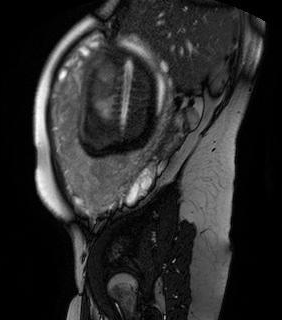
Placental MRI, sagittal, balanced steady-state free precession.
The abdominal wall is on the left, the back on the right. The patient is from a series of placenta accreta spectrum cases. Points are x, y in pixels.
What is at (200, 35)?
Maternal liver.
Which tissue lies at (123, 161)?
Placenta.
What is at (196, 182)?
Subcutaneous fat.
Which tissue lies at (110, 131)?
Fetal trunk.